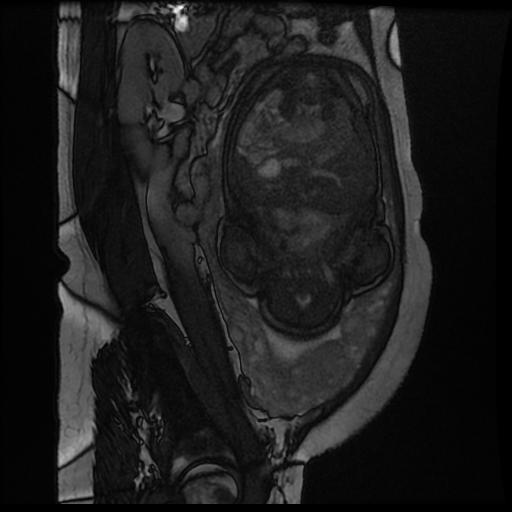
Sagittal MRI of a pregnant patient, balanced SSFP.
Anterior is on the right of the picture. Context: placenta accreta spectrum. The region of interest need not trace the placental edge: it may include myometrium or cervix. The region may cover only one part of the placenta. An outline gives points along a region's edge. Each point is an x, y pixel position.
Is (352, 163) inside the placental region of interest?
No, it lies outside the region.
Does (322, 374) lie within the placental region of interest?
Yes, it is inside.
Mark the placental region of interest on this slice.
Placental region of interest: outline (210, 270) (249, 390) (271, 416) (300, 412) (338, 389) (357, 371) (388, 287) (361, 298) (345, 315) (344, 336) (310, 349) (287, 365) (270, 356) (250, 302) (237, 298) (221, 276).